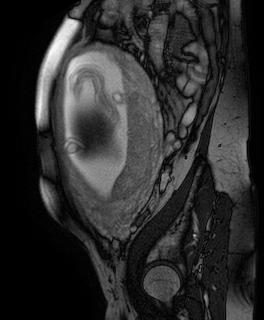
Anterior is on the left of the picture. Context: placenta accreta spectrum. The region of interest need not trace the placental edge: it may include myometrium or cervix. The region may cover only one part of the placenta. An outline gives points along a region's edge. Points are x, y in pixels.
Sagittal MRI of the gravid uterus, BTFE (balanced gradient echo), slices from one side toward the other.
Image 1: placental region of interest, outline 110,48 131,56 150,79 165,143 151,193 126,239 115,235 111,240 100,233 98,226 112,198 114,182 125,166 129,135 124,73 111,59.
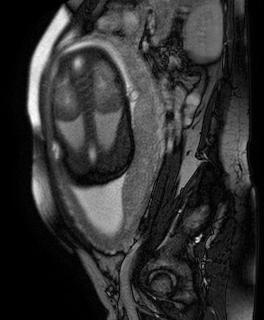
Image 2: region of interest, outline 112,35 124,38 136,46 147,61 161,94 166,134 162,164 135,238 129,248 123,251 119,241 125,218 122,193 136,155 135,108 140,100 141,89.
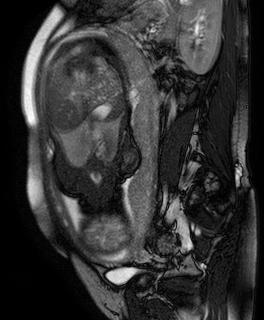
Image 3: region of interest, outline 114,26 125,30 149,58 158,101 157,188 153,212 144,240 143,254 130,261 124,261 124,258 136,232 136,219 129,190 142,163 132,122 138,87 130,80 126,64 108,34.
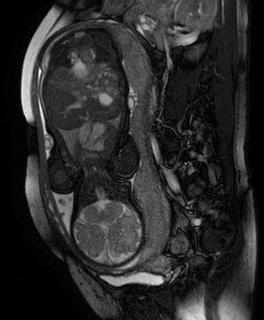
Image 4: region of interest, outline 96,20 116,20 128,27 147,49 152,65 152,83 147,98 149,145 172,218 162,252 170,257 171,265 169,271 164,273 134,268 142,256 148,235 146,218 135,199 140,151 130,132 139,96 129,81 120,39 110,29 98,26.
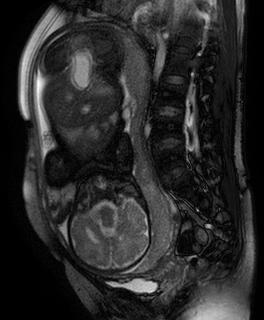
Image 5: region of interest, outline 118,23 142,45 150,62 150,89 143,135 161,184 172,196 181,215 174,249 175,255 185,261 187,269 179,286 131,274 151,249 153,219 135,174 135,151 130,129 138,110 138,96 131,93 129,88 128,54.
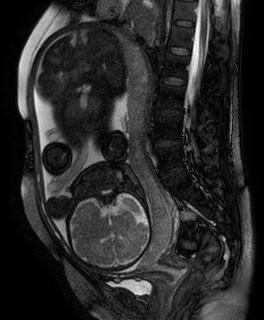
Image 6: region of interest, outline 117,28 139,42 150,59 155,75 156,93 146,151 158,178 179,210 175,249 187,261 187,274 183,281 179,287 170,289 139,277 134,272 151,244 153,224 147,193 130,160 127,130 128,69.
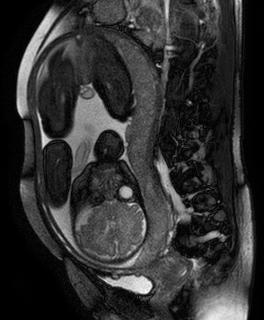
Image 7: region of interest, outline 107,27 131,35 141,43 148,50 156,71 160,99 153,162 165,197 171,201 173,218 173,225 166,236 166,245 159,254 174,253 186,260 189,267 180,283 160,286 146,276 140,273 138,276 132,272 150,231 149,214 127,141 127,131 134,122 138,98 126,56 109,38.
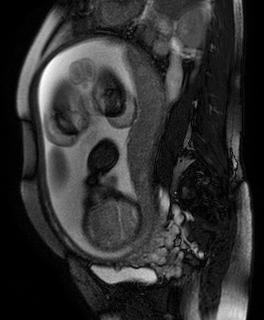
Image 8: region of interest, outline 129,42 152,57 163,79 166,109 154,175 158,191 158,222 163,233 144,257 127,261 122,259 137,242 143,224 143,212 130,170 128,150 140,106 129,58.
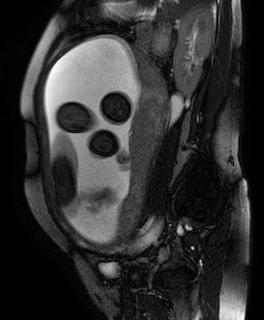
Image 9: region of interest, outline 135,44 147,52 161,71 169,94 168,117 147,184 143,211 133,244 125,253 107,252 104,250 115,240 119,214 130,189 129,137 143,91 132,46.
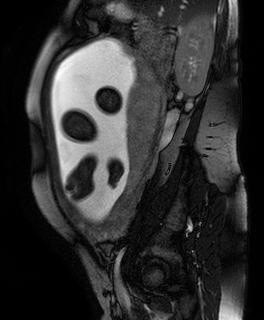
Image 10: region of interest, outline 125,43 135,47 149,61 165,87 163,112 178,109 178,116 170,141 158,152 153,174 143,190 124,236 95,241 83,231 98,225 110,215 113,206 125,191 130,173 128,101 140,70 138,60 127,51.
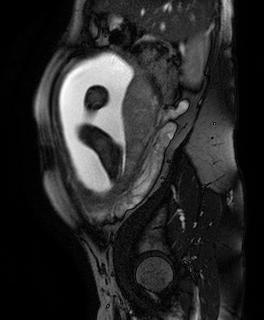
Image 11: region of interest, outline 140,67 151,78 156,93 155,124 172,123 175,125 175,133 164,149 160,171 151,189 122,219 118,218 103,225 96,223 85,212 76,195 76,183 91,193 108,195 126,175 127,133 123,104.